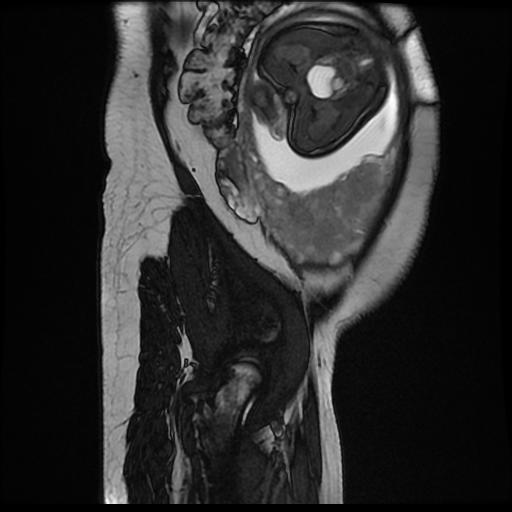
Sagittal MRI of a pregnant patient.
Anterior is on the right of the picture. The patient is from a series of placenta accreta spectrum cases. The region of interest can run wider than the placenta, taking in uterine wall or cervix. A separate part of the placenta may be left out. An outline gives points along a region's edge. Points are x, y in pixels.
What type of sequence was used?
Balanced turbo field echo.
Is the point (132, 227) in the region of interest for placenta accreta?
No.
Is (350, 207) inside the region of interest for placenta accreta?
Yes, it is inside.
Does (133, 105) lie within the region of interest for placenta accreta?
No, it lies outside the region.
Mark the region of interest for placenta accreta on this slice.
Region of interest for placenta accreta: outline (244, 116) (246, 168) (259, 216) (271, 235) (297, 259) (333, 261) (355, 249) (380, 211) (395, 174) (396, 144) (335, 184) (290, 194) (263, 172).